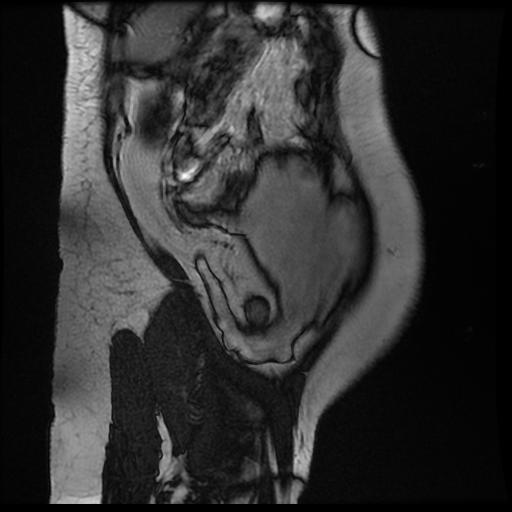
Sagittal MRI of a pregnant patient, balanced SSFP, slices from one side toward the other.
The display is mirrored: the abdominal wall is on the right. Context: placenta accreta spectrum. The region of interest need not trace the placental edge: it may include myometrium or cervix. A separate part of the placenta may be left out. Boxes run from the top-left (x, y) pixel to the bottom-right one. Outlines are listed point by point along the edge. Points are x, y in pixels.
Image 1: placental region of interest, box (242, 157) to (360, 320).
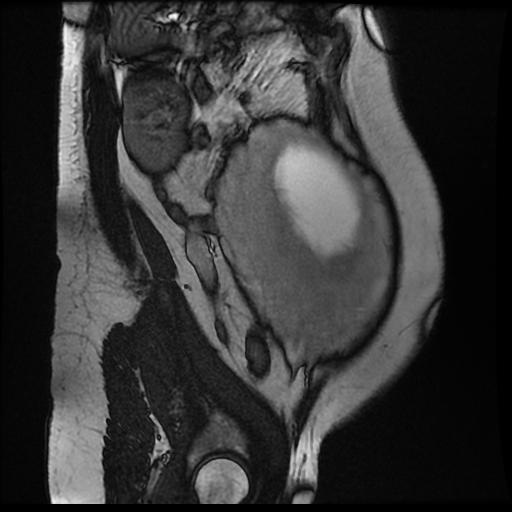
Image 2: region of interest, outline 288,118 260,126 241,142 220,179 216,215 229,266 245,291 291,354 310,356 351,340 379,309 387,213 372,181 337,149 358,197 353,250 330,257 309,252 274,188 275,156 290,142 327,143.
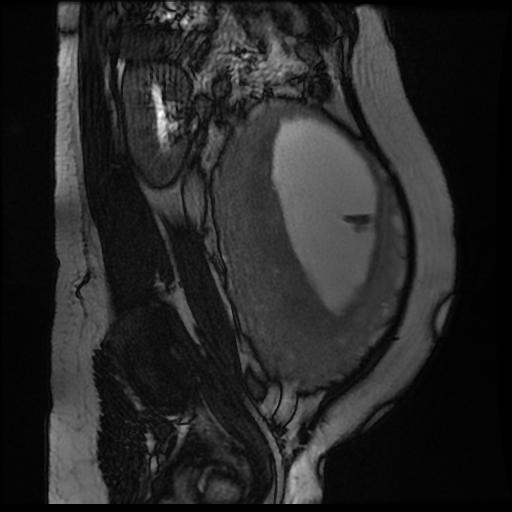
Image 3: region of interest, outline 282,96 251,108 234,131 211,179 211,206 243,334 266,374 295,392 312,393 350,371 390,320 405,267 403,222 387,174 349,133 376,182 378,232 369,277 353,306 343,314 325,307 290,240 270,170 282,122 326,119.
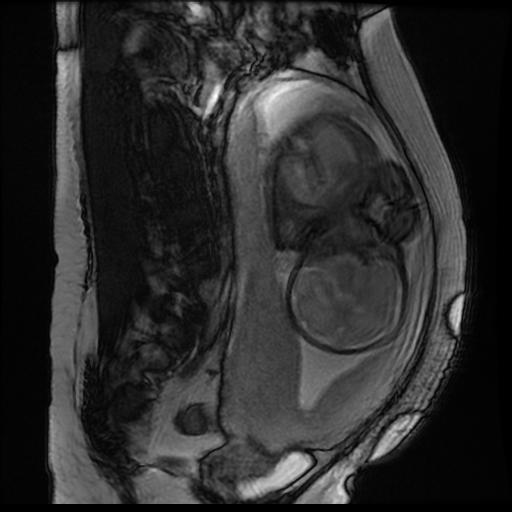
Image 4: region of interest, outline 232,199 236,304 221,383 227,440 206,452 205,469 207,480 218,483 263,475 288,450 339,444 402,380 414,338 351,371 317,407 297,408 299,351 279,306 272,256 260,226.
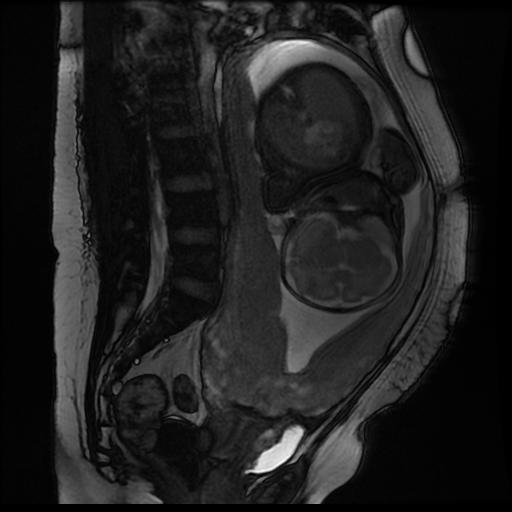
Image 5: region of interest, outline 227,71 222,117 232,172 230,226 221,285 200,335 201,377 211,451 245,467 298,414 317,414 349,392 386,351 420,295 432,213 429,174 398,288 343,327 309,363 285,374 274,253.
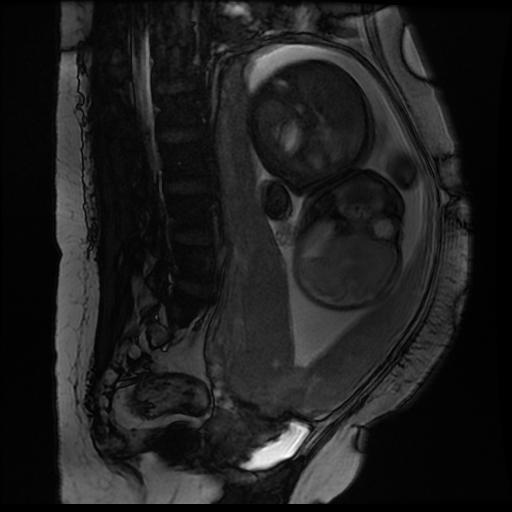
Image 6: region of interest, outline 227,63 220,79 219,167 231,257 208,328 212,395 201,452 236,464 281,433 292,407 320,418 372,375 427,291 437,238 434,227 399,288 317,363 296,370 283,264 252,179 238,74.
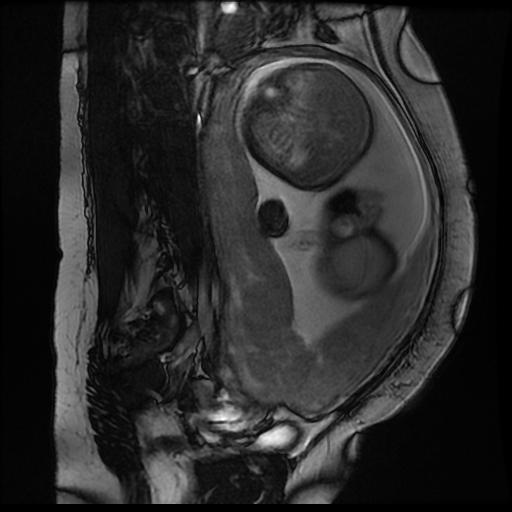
Image 7: region of interest, outline 237,68 211,93 203,136 223,305 219,373 245,410 280,405 310,418 330,414 393,356 421,315 437,268 439,231 431,213 405,271 309,345 291,322 287,273 253,219 255,185 231,120.
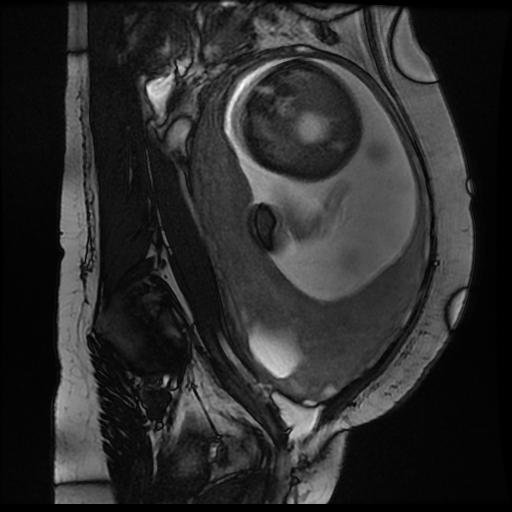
Image 8: region of interest, outline 215,88 190,140 190,177 226,320 246,363 270,386 315,407 362,375 398,337 424,288 432,233 422,186 414,236 396,261 351,296 302,307 302,292 242,224 252,196 220,125.
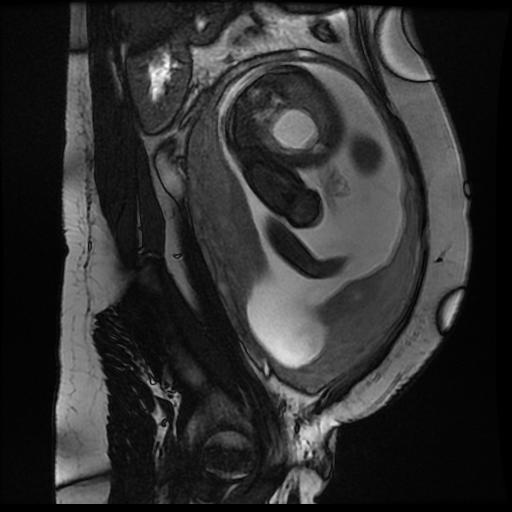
Image 9: region of interest, outline 215,104 205,107 186,146 184,177 194,233 241,345 268,373 272,371 285,384 312,392 359,363 400,320 412,296 419,269 421,221 410,171 406,164 406,214 397,248 384,267 320,306 326,334 320,352 303,365 268,355 248,326 246,306 267,260 247,196 224,152.
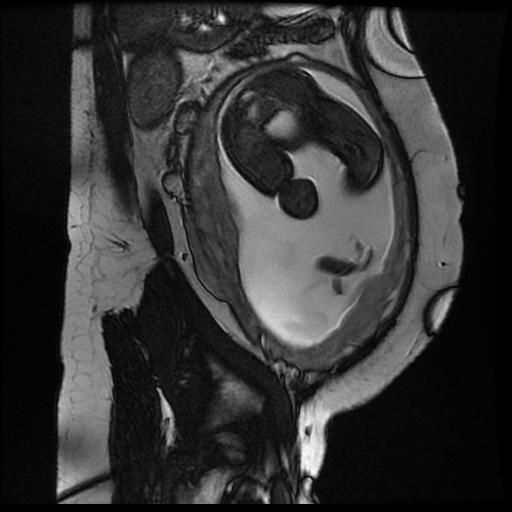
Image 10: region of interest, outline 216,96 199,117 190,143 186,174 191,216 203,254 229,304 255,342 275,356 304,367 330,366 364,344 391,312 405,279 406,196 394,153 390,154 394,236 381,273 366,281 360,299 345,321 313,350 285,348 265,331 240,289 236,233 221,192 214,154 213,127 219,106.
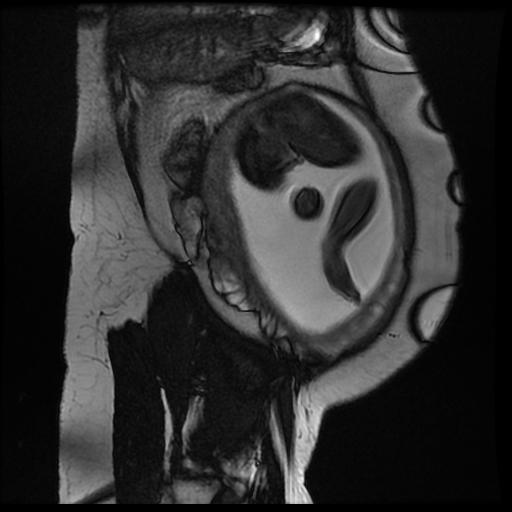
Image 11: region of interest, outline 356,108 378,141 393,207 395,229 391,258 379,285 353,317 333,328 313,333 301,333 291,329 251,278 240,245 227,175 229,138 238,111 234,112 217,138 209,164 206,201 213,238 220,255 246,286 261,314 271,325 293,341 321,350 335,347 348,340 375,320 396,289 401,266 404,218 397,174 381,133 369,115.
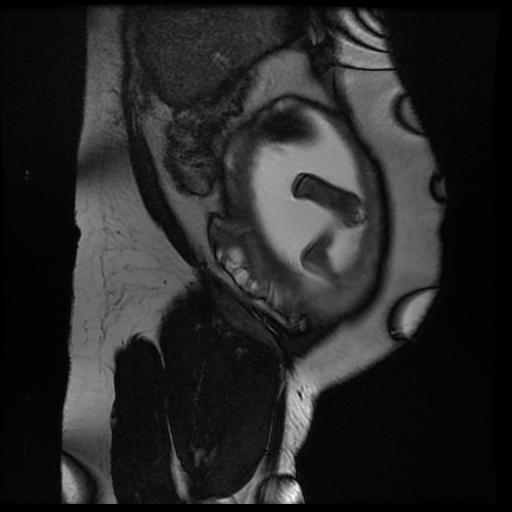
Image 12: region of interest, outline 249,116 230,138 224,171 231,225 252,275 270,297 297,320 326,318 353,307 373,279 380,241 379,206 372,171 343,130 366,197 364,248 358,263 333,285 304,276 287,264 267,241 254,209 253,124.